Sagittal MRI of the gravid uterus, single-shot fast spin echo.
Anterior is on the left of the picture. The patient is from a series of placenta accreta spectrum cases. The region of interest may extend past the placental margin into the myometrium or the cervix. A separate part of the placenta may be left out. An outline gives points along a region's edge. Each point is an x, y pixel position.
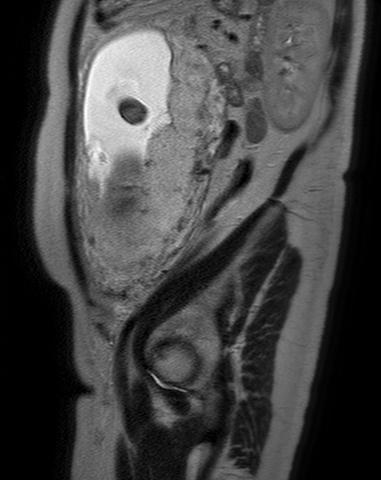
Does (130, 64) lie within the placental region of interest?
No, it lies outside the region.
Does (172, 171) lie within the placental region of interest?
Yes, it lies within the region.
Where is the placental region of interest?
Placental region of interest: outline (173, 32) (206, 51) (222, 86) (225, 119) (176, 261) (157, 284) (124, 295) (96, 284) (84, 258) (77, 185) (93, 176) (111, 221) (131, 223) (145, 212) (149, 143) (172, 117) (167, 103) (177, 82) (169, 44).